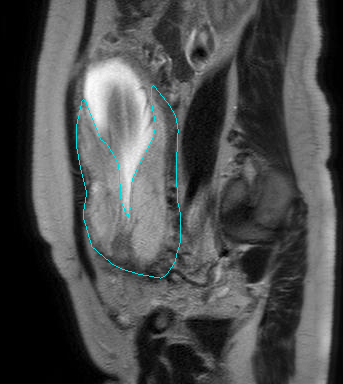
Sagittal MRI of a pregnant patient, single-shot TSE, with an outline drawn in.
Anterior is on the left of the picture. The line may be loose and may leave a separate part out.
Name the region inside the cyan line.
The region of interest for placenta accreta. From top to bottom the region covers roughly 50% of the picture. It takes up about 8% of the picture's area.